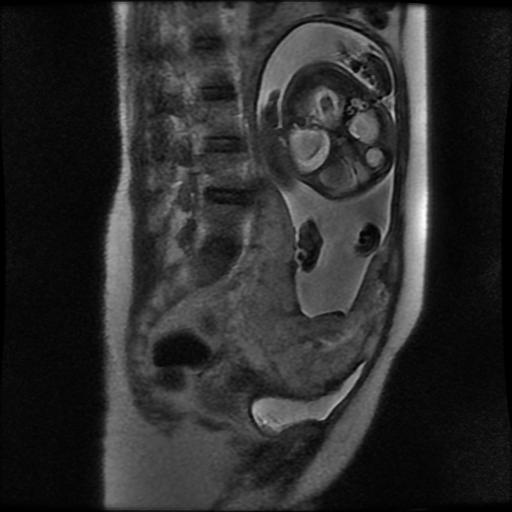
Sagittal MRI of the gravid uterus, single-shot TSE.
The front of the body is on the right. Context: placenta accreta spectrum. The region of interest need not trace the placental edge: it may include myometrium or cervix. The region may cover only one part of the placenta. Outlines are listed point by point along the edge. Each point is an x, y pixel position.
The region of interest for placenta accreta takes up about 8% of the picture's area.
{"region of interest for placenta accreta": "outline 263,177 256,180 246,256 229,290 229,336 201,372 198,392 205,409 232,413 255,398 317,398 344,382 380,338 395,277 390,227 348,314 305,319 292,294 291,221 275,185"}